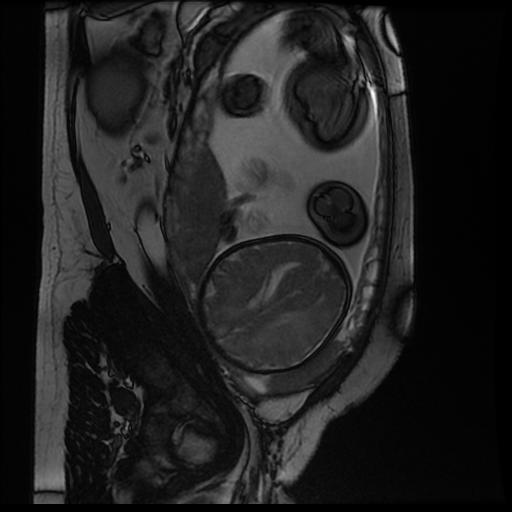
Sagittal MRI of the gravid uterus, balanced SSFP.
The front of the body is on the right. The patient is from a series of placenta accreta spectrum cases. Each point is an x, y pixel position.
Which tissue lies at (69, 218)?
Subcutaneous fat.
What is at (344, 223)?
Fetal limb.
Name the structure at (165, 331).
Iliopsoas muscle.
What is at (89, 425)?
Gluteal muscle.
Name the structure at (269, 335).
Fetal brain.